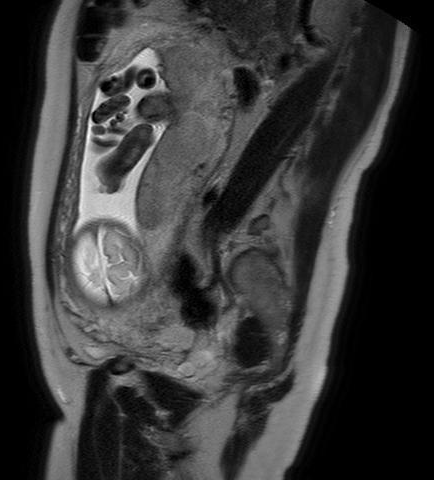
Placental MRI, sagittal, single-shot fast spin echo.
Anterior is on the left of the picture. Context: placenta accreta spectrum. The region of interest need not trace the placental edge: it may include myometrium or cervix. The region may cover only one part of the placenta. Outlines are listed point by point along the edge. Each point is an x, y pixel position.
The placental region of interest takes up about 7% of the picture's area.
{"placental region of interest": "outline 167,21 224,45 232,115 224,154 158,277 144,245 138,193 149,159 177,118 156,41"}